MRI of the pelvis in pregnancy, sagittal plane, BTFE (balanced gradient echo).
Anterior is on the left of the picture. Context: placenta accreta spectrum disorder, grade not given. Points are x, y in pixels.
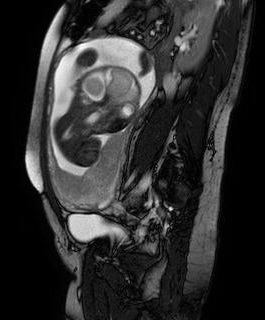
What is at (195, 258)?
Subcutaneous fat.
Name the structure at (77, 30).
Maternal bowel.
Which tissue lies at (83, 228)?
Maternal bladder.
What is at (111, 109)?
Fetal trunk.
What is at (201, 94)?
Paraspinal muscle.